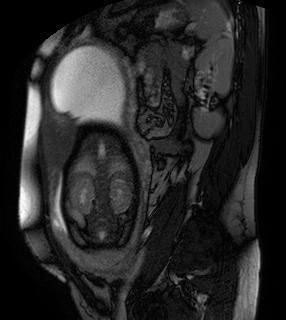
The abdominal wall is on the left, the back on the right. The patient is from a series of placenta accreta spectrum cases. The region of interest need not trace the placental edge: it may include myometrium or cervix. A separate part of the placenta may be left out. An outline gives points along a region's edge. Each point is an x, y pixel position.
Sagittal MRI of a pregnant patient.
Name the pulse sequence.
Balanced turbo field echo.
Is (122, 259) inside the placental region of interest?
Yes.
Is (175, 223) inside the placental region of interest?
No.
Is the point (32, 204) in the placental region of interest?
No, it lies outside the region.
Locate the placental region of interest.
Placental region of interest: outline (144, 211) (136, 249) (130, 267) (122, 277) (105, 279) (75, 265) (56, 239) (53, 223) (57, 217) (69, 241) (80, 250) (99, 253) (119, 251) (131, 239).